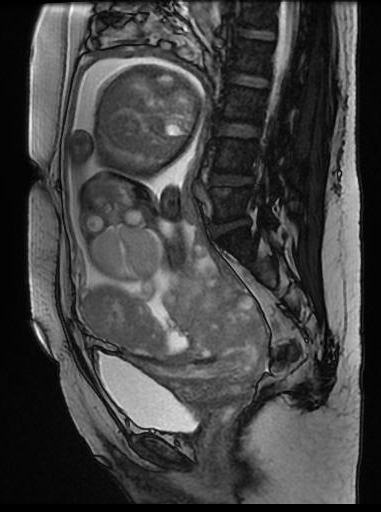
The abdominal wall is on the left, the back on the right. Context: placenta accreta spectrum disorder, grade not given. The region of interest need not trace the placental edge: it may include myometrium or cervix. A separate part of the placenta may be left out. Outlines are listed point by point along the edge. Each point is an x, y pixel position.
Sagittal MRI of a pregnant patient, BTFE (balanced gradient echo).
Placenta accreta region of interest: outline 194,166 194,201 209,240 252,295 270,337 268,371 250,397 235,414 211,410 199,418 116,346 83,330 75,318 71,277 71,271 84,289 106,285 131,296 158,323 167,349 183,355 192,340 168,313 165,293 189,261 198,234 178,196.
- The region takes up about 10% of the picture's area.
- It spans about 50% of the picture's height.